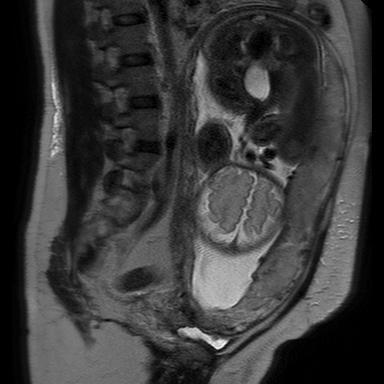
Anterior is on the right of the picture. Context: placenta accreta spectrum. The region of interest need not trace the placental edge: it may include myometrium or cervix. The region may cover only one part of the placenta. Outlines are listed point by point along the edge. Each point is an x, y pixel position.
Sagittal MRI of the gravid uterus, single-shot turbo spin echo.
Placental region of interest: outline 321,35 326,53 323,107 316,137 289,181 288,221 279,241 237,303 224,310 205,310 192,304 192,313 203,328 224,335 240,332 263,320 282,304 307,268 320,217 335,184 349,118 348,81 342,59 337,49.
- From top to bottom the region covers roughly 80% of the picture.
- It fills about 7% of the picture.